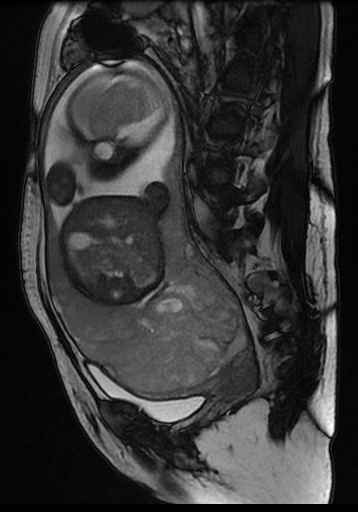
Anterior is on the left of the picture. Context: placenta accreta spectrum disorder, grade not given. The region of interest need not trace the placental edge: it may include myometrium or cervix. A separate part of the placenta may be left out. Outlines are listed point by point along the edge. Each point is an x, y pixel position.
Sagittal MRI of a pregnant patient, balanced SSFP.
The placental region of interest spans about 45% of the picture's height.
{"placental region of interest": "outline (173, 157) (182, 157) (190, 236) (236, 293) (251, 335) (257, 375) (252, 391) (240, 399) (142, 399) (90, 361) (51, 299) (45, 210) (67, 278) (80, 296) (105, 308) (140, 310) (158, 295) (165, 284) (161, 219) (169, 205) (163, 169)"}